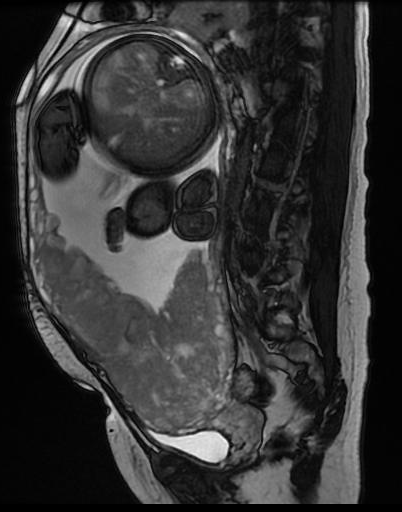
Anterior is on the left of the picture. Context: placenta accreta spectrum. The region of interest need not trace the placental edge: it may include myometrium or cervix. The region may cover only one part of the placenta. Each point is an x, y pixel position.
Placental MRI, sagittal, balanced turbo field echo.
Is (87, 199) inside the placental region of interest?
No, it is outside.
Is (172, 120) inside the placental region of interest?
No, it lies outside the region.
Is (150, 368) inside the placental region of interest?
Yes.